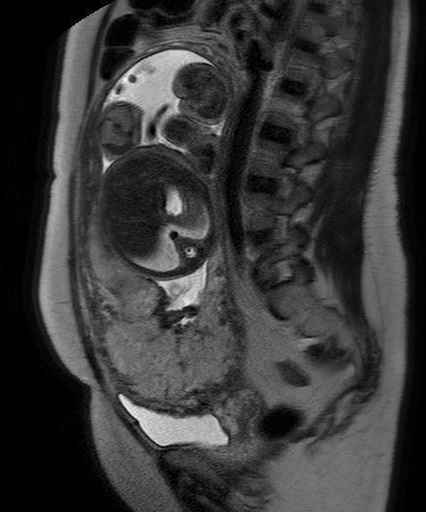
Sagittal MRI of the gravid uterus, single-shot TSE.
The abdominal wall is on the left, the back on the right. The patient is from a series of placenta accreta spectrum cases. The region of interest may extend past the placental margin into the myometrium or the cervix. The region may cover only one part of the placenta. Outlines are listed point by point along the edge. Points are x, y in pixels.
Placenta accreta region of interest: outline 98,180 99,222 109,255 129,272 163,288 157,316 169,329 188,329 199,319 209,261 222,226 229,297 244,327 240,397 204,415 182,418 137,404 117,387 98,341 74,256 78,210.
From top to bottom the region covers roughly 45% of the picture. It fills about 9% of the picture.